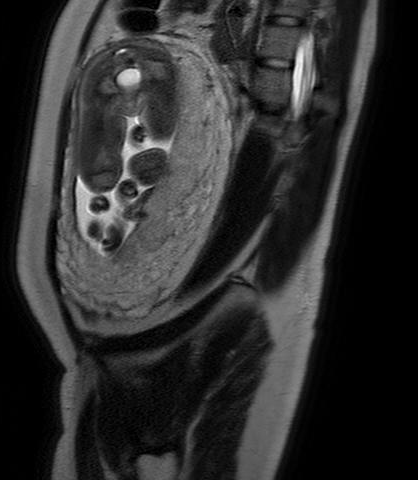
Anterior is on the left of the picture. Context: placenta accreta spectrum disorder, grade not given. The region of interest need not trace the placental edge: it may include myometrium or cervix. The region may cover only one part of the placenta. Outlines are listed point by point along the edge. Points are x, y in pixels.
Placental MRI, sagittal, single-shot turbo spin echo (ssh-TSE).
Placental region of interest: outline 184,40 195,44 224,80 230,161 219,208 180,286 152,312 128,319 91,314 73,302 140,228 172,160 181,129 176,52.
The region takes up about 9% of the picture's area.